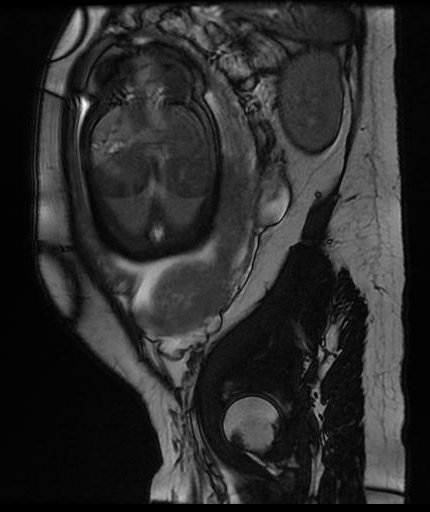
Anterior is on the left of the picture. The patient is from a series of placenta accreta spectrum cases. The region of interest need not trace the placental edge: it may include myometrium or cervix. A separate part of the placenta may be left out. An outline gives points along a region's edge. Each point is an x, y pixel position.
Sagittal MRI of the gravid uterus, balanced turbo field echo.
Measurements: At its thickest the placenta accreta region of interest measures about 25% of its long extent.
Position of the placenta accreta region of interest: outline 207,70 230,88 249,122 259,179 276,168 290,189 279,217 259,229 254,258 222,326 179,355 150,336 141,313 151,307 173,261 203,265 217,255 225,144.